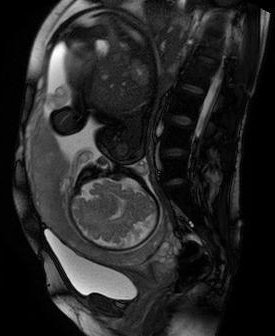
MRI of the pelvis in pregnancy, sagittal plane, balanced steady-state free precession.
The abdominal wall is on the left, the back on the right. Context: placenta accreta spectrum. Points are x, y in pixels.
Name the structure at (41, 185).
Placenta.
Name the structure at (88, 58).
Fetal trunk.
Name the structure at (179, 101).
Maternal vertebral body.
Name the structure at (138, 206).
Fetal brain.
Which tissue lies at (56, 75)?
Amniotic fluid.